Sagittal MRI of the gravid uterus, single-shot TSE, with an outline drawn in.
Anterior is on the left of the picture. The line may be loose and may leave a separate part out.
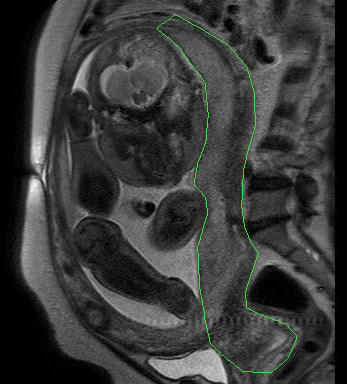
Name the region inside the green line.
The placenta accreta region of interest. At its thickest the region measures about 15% of its long extent.